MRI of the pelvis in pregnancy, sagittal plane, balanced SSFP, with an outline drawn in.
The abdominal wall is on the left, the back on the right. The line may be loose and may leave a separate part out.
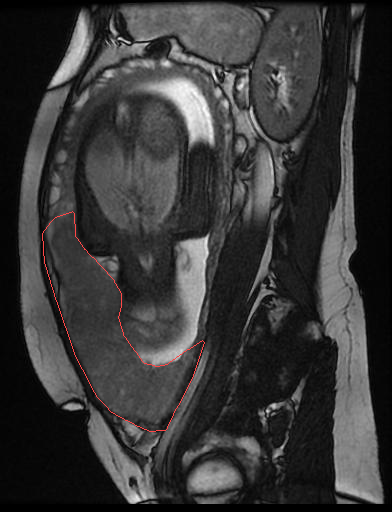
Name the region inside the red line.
The placenta accreta region of interest. It fills about 6% of the picture. At its thickest the region measures about 25% of its long extent.